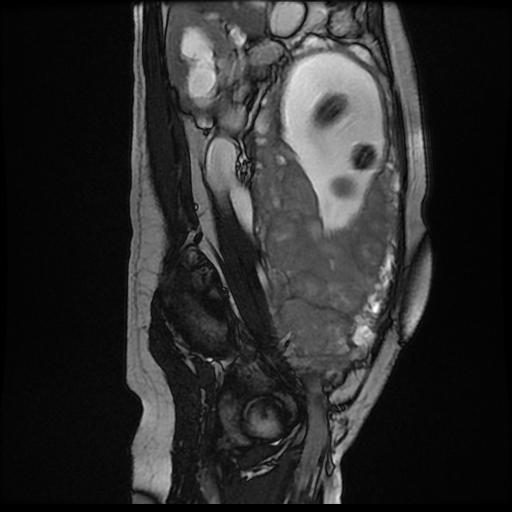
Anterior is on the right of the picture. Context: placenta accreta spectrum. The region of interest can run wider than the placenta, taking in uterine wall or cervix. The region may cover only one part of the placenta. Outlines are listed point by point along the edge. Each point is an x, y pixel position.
Placental MRI, sagittal, balanced SSFP.
From top to bottom the placental region of interest covers roughly 55% of the picture. It fills about 9% of the picture.
{"placental region of interest": "outline 260,96 250,196 268,234 279,331 294,361 314,374 345,369 365,355 386,299 397,180 392,150 351,225 324,235 316,188 285,154"}